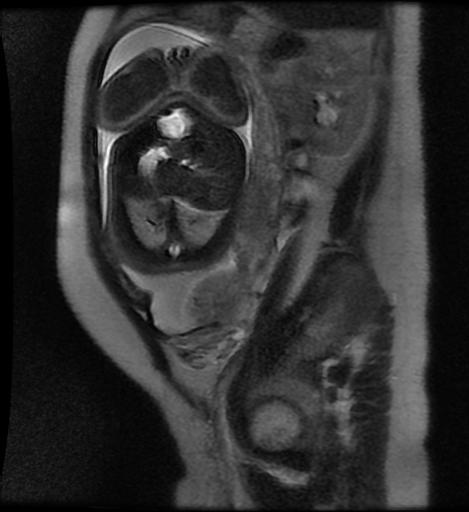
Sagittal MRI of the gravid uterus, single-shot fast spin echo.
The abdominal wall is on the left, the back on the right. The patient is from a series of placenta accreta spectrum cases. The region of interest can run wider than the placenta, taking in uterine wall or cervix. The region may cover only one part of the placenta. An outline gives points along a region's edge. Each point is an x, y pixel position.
The region of interest for placenta accreta takes up about 3% of the picture's area. At its thickest the region measures about 20% of its long extent.
{"region of interest for placenta accreta": "outline 253,99 265,107 280,155 276,237 258,291 236,322 209,331 178,331 189,331 204,321 194,298 241,259 255,150"}